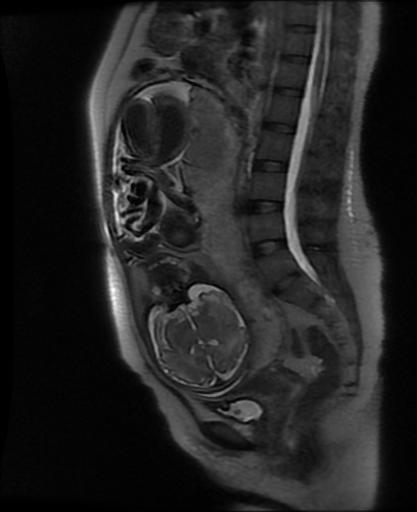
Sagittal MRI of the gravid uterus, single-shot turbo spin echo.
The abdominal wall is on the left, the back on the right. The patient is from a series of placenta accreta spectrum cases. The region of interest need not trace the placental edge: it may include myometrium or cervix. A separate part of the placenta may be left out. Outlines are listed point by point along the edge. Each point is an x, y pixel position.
Placental region of interest: outline (202, 83) (231, 97) (246, 124) (239, 197) (250, 254) (282, 319) (279, 360) (304, 383) (276, 405) (234, 389) (255, 336) (240, 295) (208, 261) (200, 207) (184, 181) (192, 93).
The region fills about 7% of the picture. At its thickest the region measures about 20% of its long extent.